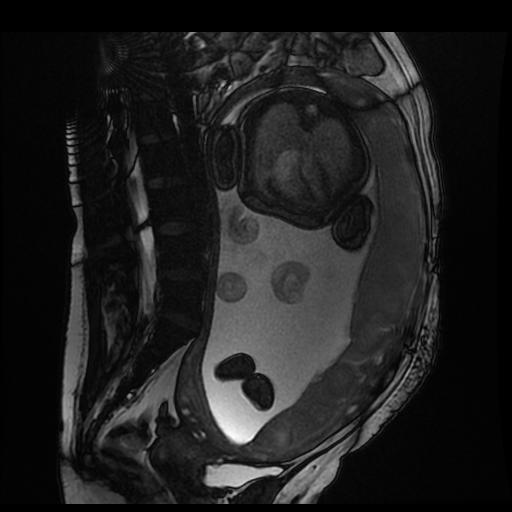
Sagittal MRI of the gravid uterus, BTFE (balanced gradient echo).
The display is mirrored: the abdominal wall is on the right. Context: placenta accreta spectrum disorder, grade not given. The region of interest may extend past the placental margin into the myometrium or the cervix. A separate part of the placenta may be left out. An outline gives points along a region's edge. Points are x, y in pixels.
Region of interest for placenta accreta: outline 379,117 361,118 379,162 379,226 350,339 326,376 252,443 219,445 186,425 166,436 151,458 171,473 199,473 207,463 274,465 299,458 358,411 361,387 416,299 426,264 426,212 405,126.
The region is at most about 15% as thick as it is long.